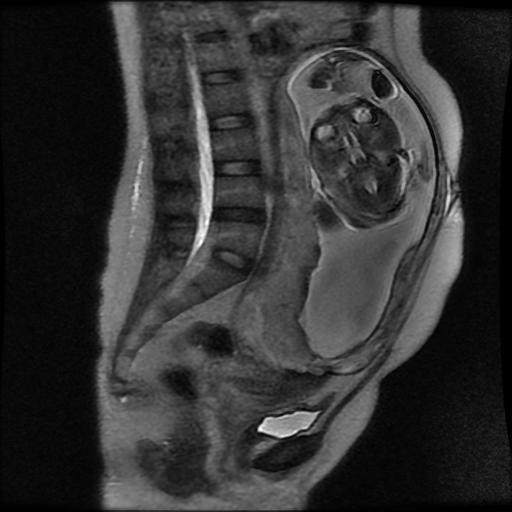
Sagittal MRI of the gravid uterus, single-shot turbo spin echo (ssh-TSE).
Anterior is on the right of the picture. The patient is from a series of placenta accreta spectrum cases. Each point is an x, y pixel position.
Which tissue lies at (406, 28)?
Subcutaneous fat.
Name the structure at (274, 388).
Cervix.
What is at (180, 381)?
Rectum or sigmoid colon.